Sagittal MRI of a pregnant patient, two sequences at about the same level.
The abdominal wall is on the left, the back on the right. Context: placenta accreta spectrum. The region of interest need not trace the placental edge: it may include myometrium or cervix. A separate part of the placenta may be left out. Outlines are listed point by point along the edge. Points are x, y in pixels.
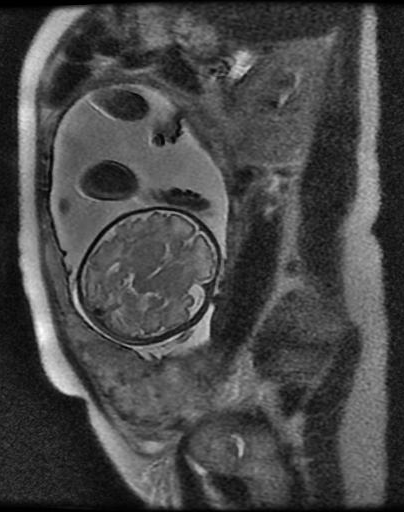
Image 1, single-shot turbo spin echo (ssh-TSE): placental region of interest, outline 48,231 74,313 94,331 130,346 158,365 192,354 208,340 214,345 218,350 216,396 206,411 166,435 135,430 106,403 73,350 46,258.
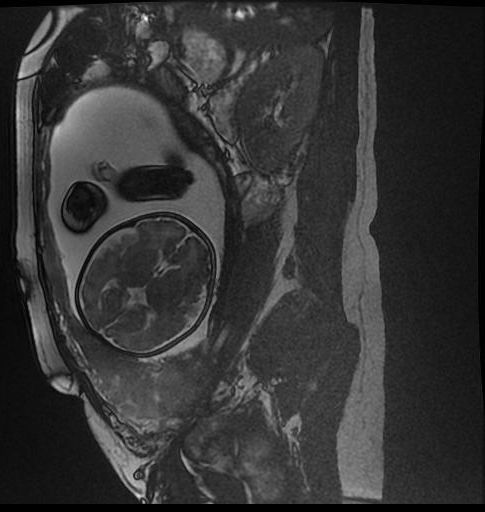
Image 2, balanced SSFP: region of interest, outline 42,222 49,223 70,313 93,337 147,362 189,352 203,340 212,349 218,364 209,388 176,430 138,433 92,389 68,347 48,285.